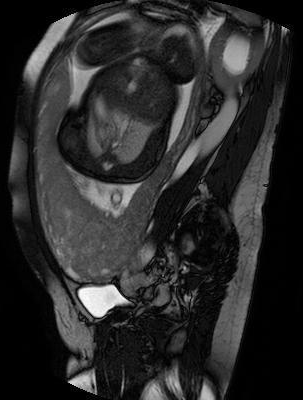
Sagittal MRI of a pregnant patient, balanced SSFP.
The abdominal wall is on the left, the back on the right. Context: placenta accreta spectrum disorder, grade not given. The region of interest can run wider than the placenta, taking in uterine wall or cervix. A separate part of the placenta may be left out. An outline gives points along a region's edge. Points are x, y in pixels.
Placenta accreta region of interest: outline 63,51 68,95 55,141 64,170 89,206 121,216 174,144 172,172 156,194 141,240 125,266 102,283 76,283 62,269 48,248 38,209 34,118 48,65.
- The region fills about 9% of the picture.